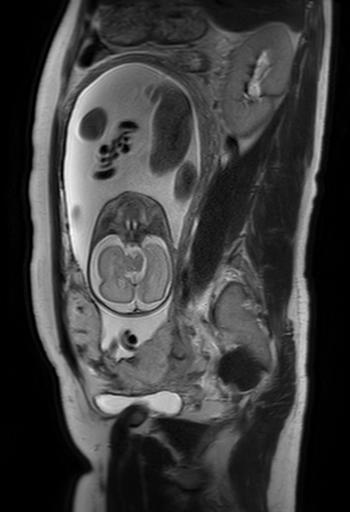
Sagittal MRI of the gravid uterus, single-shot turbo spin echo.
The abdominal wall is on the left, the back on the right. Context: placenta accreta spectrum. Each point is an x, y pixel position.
Maternal kidney: (236, 116).
Fetal limb: (94, 124).
Amniotic fluid: (134, 173).
Paraspinal muscle: (279, 201).
Iliopsoas muscle: (227, 201).
Gluteal muscle: (248, 472).